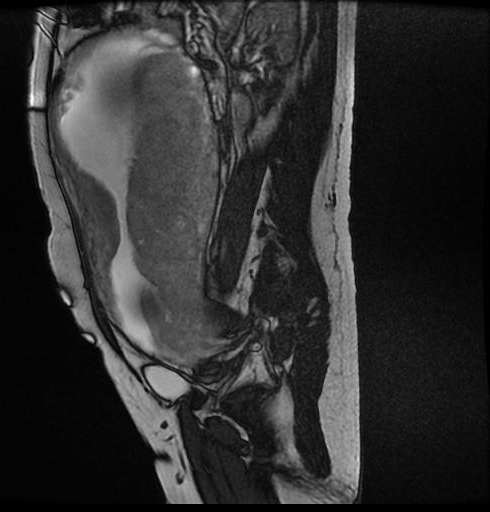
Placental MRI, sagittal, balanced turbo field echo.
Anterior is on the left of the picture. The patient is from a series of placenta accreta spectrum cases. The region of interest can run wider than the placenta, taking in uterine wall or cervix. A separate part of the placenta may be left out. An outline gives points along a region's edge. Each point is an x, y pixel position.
Position of the placenta accreta region of interest: outline 160,54 186,55 198,67 219,153 205,248 209,352 191,374 162,359 142,313 141,294 150,281 136,264 128,218 129,179 142,132 137,63.
- At its thickest the region measures about 30% of its long extent.